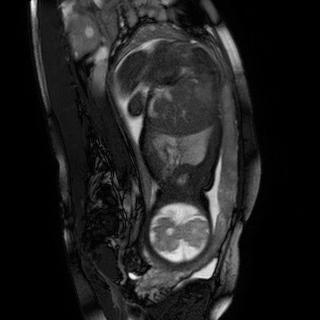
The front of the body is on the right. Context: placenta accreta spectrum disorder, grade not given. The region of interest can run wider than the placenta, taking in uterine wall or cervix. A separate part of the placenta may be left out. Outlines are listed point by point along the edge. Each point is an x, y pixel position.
Sagittal MRI of a pregnant patient, balanced steady-state free precession.
Position of the placental region of interest: outline 227,80 223,84 222,91 225,140 222,176 219,183 221,208 218,215 212,246 199,261 182,269 172,269 157,265 153,266 140,281 143,287 162,288 172,286 182,277 188,276 193,271 203,266 212,259 213,254 217,250 229,227 237,195 238,136 233,95.
Measurements: At its thickest the region measures about 10% of its long extent. It fills about 3% of the picture.